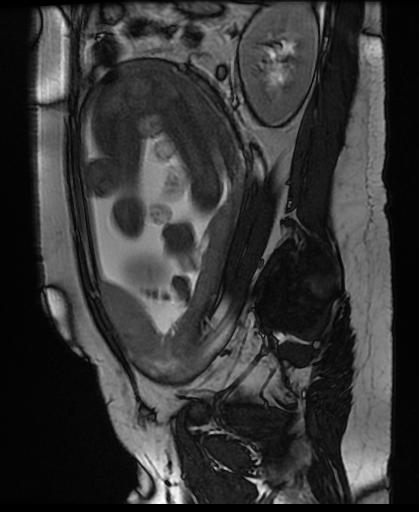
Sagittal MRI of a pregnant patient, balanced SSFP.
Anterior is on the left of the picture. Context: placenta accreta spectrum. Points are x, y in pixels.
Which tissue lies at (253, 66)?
Maternal kidney.
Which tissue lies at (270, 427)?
Hip or thigh muscle.
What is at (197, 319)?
Placenta.
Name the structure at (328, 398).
Gluteal muscle.
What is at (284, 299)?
Hip bone.